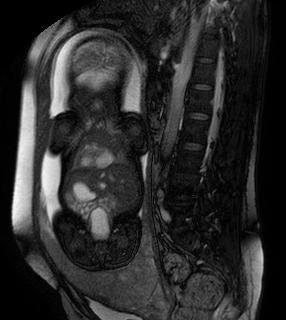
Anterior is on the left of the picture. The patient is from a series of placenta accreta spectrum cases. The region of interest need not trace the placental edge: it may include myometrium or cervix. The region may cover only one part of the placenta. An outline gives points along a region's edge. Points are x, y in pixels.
Placental MRI, sagittal, BTFE (balanced gradient echo).
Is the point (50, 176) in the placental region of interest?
No, it lies outside the region.
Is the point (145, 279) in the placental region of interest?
Yes.
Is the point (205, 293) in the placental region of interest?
No, it lies outside the region.
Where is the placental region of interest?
Placental region of interest: outline (149, 185) (157, 252) (162, 272) (172, 289) (166, 311) (154, 318) (115, 310) (76, 288) (49, 257) (38, 223) (39, 192) (43, 195) (43, 212) (54, 240) (61, 253) (75, 268) (104, 272) (130, 267) (139, 252) (143, 209).